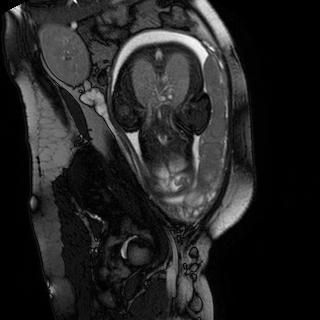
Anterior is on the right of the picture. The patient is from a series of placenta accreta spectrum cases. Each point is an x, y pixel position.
Sagittal MRI of a pregnant patient, balanced SSFP.
Position of the maternal kidney: (79, 65).
Position of the fetal trunk: (146, 82).
Position of the fetal limb: (196, 114).
Position of the placenta: (210, 164).
Position of the iliopsoas muscle: (126, 199).
Position of the gluteal muscle: (76, 239) and (89, 285).